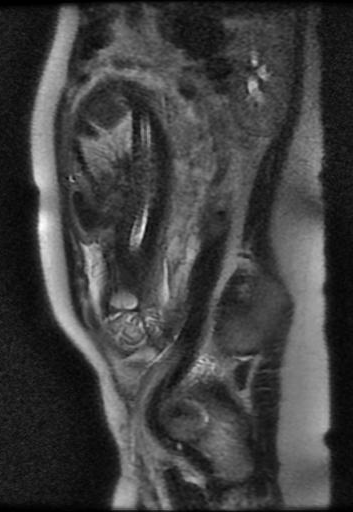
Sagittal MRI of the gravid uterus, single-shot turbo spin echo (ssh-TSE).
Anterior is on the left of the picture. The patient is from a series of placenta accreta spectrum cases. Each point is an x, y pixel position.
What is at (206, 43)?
Maternal bowel.
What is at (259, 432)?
Gluteal muscle.
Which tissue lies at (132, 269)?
Fetal limb.
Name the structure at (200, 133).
Placenta.